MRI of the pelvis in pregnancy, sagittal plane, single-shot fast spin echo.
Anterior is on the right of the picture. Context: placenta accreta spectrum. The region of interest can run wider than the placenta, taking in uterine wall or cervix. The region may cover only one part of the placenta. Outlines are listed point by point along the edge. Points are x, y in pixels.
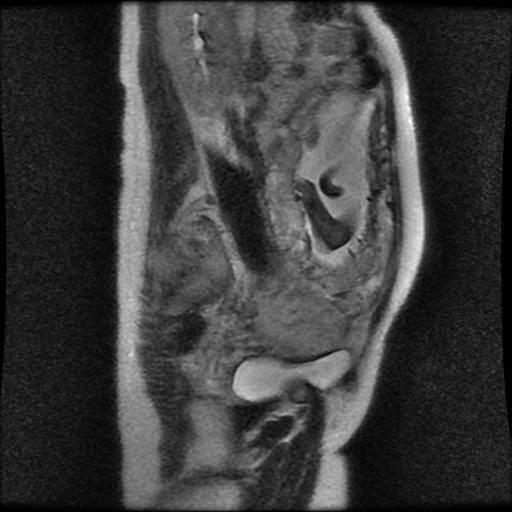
From top to bottom the placental region of interest covers roughly 50% of the picture.
Position of the placental region of interest: outline 305,102 285,121 269,148 266,201 275,236 275,261 233,301 237,322 251,350 260,358 291,365 309,363 358,340 385,282 394,249 393,191 378,131 376,171 359,250 336,265 323,265 312,253 297,200 298,137.